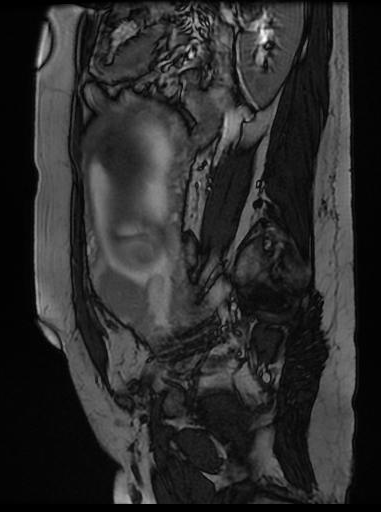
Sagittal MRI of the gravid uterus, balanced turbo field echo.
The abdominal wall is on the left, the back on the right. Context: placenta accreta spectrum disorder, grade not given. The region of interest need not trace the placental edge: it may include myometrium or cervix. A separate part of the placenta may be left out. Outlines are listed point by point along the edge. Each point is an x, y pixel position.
- The region of interest for placenta accreta is at most about 45% as thick as it is long.
- It fills about 3% of the picture.
Position of the region of interest for placenta accreta: outline 174,221 189,287 196,301 197,317 164,342 150,348 110,311 96,289 96,277 107,266 139,288 145,287 157,271 168,280 173,273 171,233.